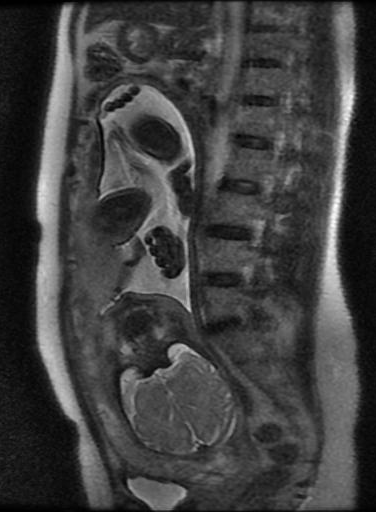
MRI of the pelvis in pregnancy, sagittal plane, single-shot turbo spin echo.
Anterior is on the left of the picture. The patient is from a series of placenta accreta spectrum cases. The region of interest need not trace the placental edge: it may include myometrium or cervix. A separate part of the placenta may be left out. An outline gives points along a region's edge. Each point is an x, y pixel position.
{"region of interest for placenta accreta": "outline 96,118 90,229 113,257 113,264 106,293 94,309 94,326 98,351 124,428 130,440 145,454 174,464 208,463 225,455 242,429 254,451 254,464 238,478 218,484 191,485 139,473 117,455 88,398 71,354 67,327 68,238 74,150"}
At its thickest the region measures about 10% of its long extent.